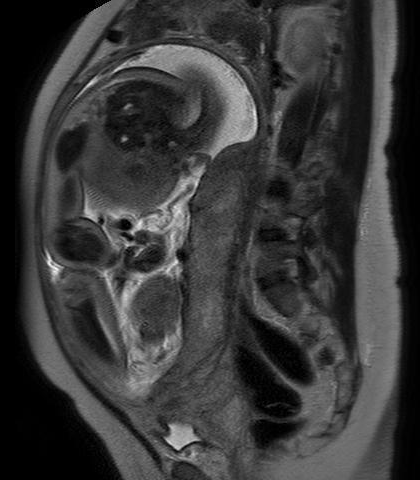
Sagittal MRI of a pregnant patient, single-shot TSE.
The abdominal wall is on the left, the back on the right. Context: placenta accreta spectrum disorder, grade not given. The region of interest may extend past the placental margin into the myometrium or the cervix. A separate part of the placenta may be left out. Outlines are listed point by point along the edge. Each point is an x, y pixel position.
Region of interest for placenta accreta: outline (245, 143) (264, 147) (233, 321) (246, 414) (242, 445) (237, 445) (217, 442) (192, 418) (155, 408) (149, 397) (186, 342) (191, 207) (212, 160) (223, 148).
At its thickest the region measures about 25% of its long extent.